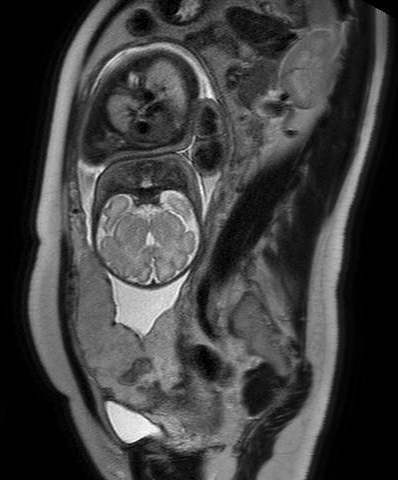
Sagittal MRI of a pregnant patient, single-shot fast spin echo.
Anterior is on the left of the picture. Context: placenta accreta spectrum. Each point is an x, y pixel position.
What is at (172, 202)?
Fetal brain.
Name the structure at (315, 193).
Paraspinal muscle.
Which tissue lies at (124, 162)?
Fetal face or neck.
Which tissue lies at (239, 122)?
Maternal bowel.
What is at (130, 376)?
Placenta.